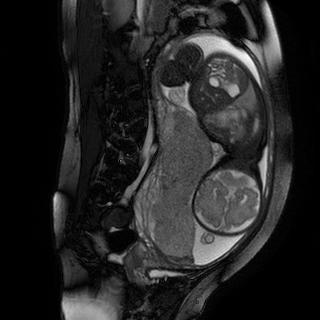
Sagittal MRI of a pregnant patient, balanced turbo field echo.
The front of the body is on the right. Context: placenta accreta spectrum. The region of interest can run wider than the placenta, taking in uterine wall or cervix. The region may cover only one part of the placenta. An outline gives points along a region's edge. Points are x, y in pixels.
Position of the region of interest for placenta accreta: outline 153,98 157,149 131,200 133,222 141,237 123,257 137,268 194,268 189,196 200,172 211,161 210,141 184,110.
The region spans about 55% of the picture's height. It fills about 9% of the picture.